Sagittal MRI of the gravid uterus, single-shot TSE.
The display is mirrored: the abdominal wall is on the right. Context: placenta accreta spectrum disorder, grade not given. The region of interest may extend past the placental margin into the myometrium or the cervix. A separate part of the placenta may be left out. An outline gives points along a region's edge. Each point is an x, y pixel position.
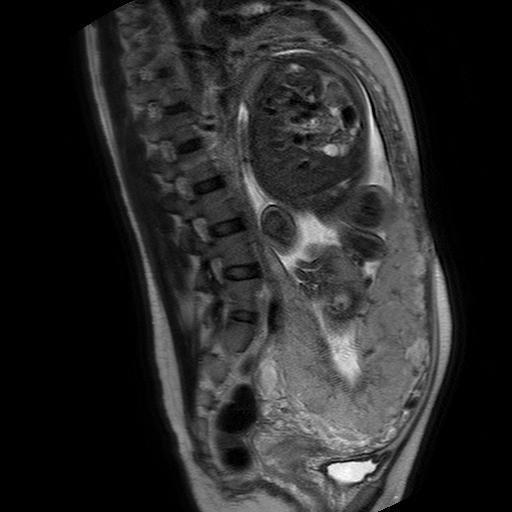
{"region of interest for placenta accreta": "outline 397,207 392,257 367,299 358,338 361,373 351,389 337,385 305,295 266,249 286,308 282,334 263,365 270,414 253,442 277,468 303,469 388,444 418,405 431,315"}
From top to bottom the region covers roughly 50% of the picture. It fills about 9% of the picture.